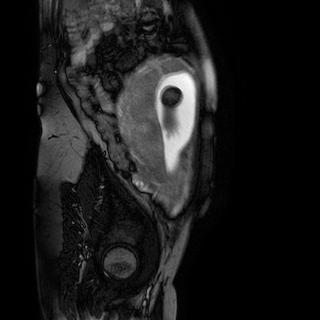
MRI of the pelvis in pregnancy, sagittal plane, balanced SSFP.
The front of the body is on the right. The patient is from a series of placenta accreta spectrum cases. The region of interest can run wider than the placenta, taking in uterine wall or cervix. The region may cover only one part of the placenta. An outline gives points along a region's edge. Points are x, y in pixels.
At its thickest the placenta accreta region of interest measures about 25% of its long extent.
Position of the placenta accreta region of interest: outline 166,54 151,56 127,80 117,116 137,170 134,172 134,185 139,190 150,192 170,212 176,213 185,199 191,174 191,144 190,142 183,149 178,166 173,176 169,177 164,169 162,140 152,109 152,96 154,86 163,74 182,69 192,72 193,68 182,58.